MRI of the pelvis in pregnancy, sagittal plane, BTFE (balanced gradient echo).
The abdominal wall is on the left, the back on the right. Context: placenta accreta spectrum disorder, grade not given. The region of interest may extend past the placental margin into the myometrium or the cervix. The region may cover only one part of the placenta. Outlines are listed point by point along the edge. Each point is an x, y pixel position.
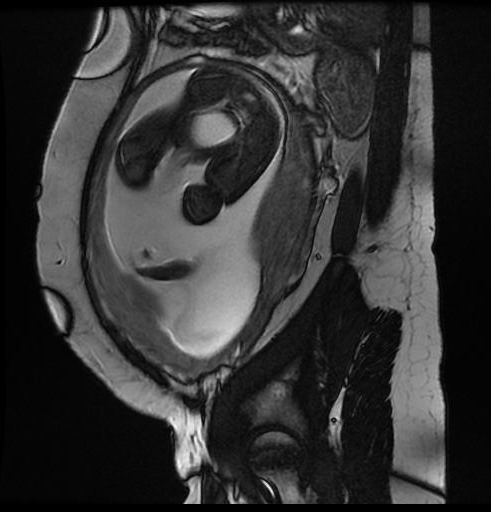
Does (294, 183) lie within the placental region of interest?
Yes, it is inside.
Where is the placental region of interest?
Placental region of interest: outline 293,113 311,137 313,197 289,272 263,326 238,361 196,378 179,379 117,331 94,283 86,225 100,175 103,173 103,233 114,264 151,294 164,329 181,350 210,356 239,333 260,301 262,266 251,249 253,231 283,160.